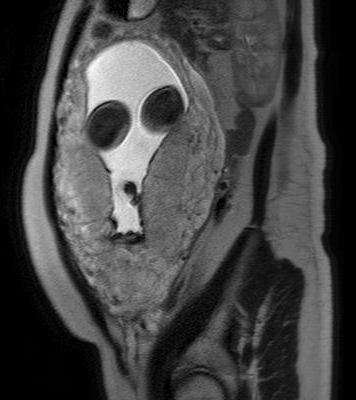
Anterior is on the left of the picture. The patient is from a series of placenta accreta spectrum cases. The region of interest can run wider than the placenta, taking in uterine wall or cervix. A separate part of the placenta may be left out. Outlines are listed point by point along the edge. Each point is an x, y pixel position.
Placental MRI, sagittal.
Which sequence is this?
Single-shot fast spin echo.
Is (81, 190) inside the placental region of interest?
Yes.
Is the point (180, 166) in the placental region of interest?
Yes, it is inside.
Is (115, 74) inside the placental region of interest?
No, it lies outside the region.
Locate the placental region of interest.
Placental region of interest: outline 211,105 226,150 205,220 163,305 139,315 113,315 92,296 58,228 51,184 56,152 66,142 77,142 95,153 109,185 109,234 130,247 140,245 145,236 143,190 155,153 197,107.